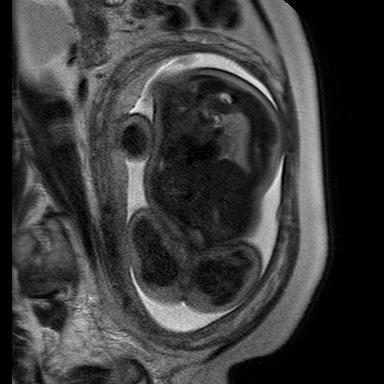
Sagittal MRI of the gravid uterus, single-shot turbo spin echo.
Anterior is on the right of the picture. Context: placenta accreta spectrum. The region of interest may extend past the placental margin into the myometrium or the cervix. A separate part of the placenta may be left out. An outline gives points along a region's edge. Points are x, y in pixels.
The region of interest for placenta accreta fills about 6% of the picture.
{"region of interest for placenta accreta": "outline 159,44 147,45 127,55 107,78 93,102 90,141 92,182 114,285 127,316 141,331 156,340 158,338 133,287 129,271 124,232 127,181 124,163 113,148 110,132 113,124 134,104 144,84 171,55 207,49"}